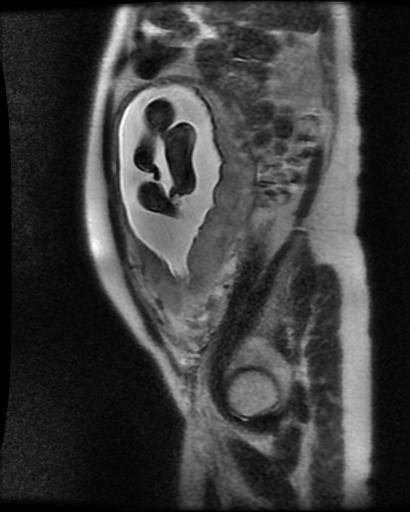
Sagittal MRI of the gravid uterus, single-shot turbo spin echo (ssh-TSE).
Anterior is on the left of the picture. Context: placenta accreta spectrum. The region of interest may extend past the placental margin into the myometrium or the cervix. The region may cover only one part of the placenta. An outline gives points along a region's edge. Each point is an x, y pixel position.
Region of interest for placenta accreta: outline 198,85 212,87 242,113 252,154 253,195 232,283 211,340 192,350 170,342 150,315 127,274 123,238 128,230 166,264 170,276 182,287 189,282 189,252 213,206 214,189 227,160 220,149 212,110.
Measurements: The region takes up about 6% of the picture's area.